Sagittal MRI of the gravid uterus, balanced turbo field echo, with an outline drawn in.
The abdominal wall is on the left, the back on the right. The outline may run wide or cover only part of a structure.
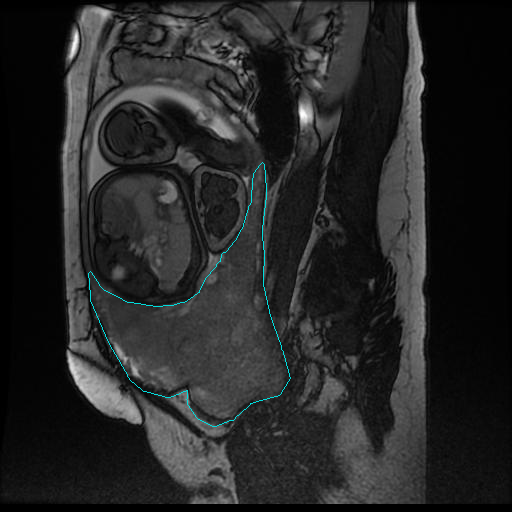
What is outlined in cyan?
The region of interest for placenta accreta. It is at most about 40% as thick as it is long. It fills about 8% of the picture.